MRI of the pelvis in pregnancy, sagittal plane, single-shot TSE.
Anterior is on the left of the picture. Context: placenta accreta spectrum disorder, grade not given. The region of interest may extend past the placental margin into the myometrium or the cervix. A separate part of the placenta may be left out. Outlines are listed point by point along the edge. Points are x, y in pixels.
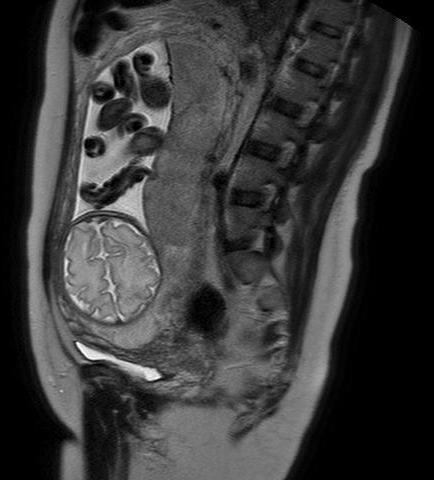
Placenta accreta region of interest: outline (168, 13) (198, 14) (221, 32) (238, 62) (238, 104) (202, 189) (196, 272) (175, 325) (163, 261) (143, 205) (149, 179) (159, 174) (157, 153) (172, 127).
The region fills about 8% of the picture. It is at most about 20% as thick as it is long.